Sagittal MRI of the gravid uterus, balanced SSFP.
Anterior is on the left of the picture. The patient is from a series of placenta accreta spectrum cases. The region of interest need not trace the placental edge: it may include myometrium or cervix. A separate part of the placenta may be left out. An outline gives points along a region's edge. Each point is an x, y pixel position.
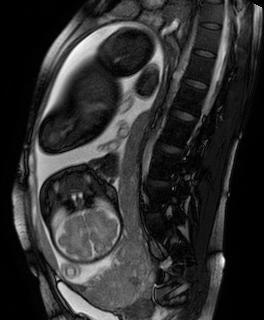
The region of interest for placenta accreta takes up about 8% of the picture's area.
{"region of interest for placenta accreta": "outline (151, 109) (154, 112) (142, 149) (139, 206) (145, 239) (154, 260) (154, 277) (149, 298) (152, 308) (150, 315) (133, 316) (99, 307) (60, 280) (36, 243) (35, 224) (37, 219) (40, 221) (59, 271) (66, 281) (82, 285) (110, 272) (127, 236) (118, 183) (124, 150) (136, 119)"}